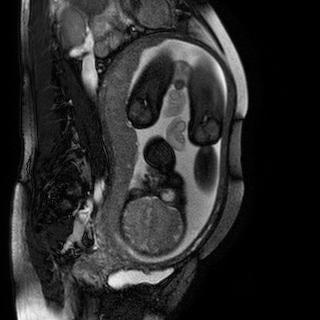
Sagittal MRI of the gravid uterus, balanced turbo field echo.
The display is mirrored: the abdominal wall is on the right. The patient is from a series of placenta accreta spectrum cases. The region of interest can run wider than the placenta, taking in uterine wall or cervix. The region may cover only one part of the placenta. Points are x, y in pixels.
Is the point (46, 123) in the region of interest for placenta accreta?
No, it is outside.
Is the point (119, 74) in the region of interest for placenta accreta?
Yes, it is inside.
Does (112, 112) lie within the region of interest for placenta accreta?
Yes.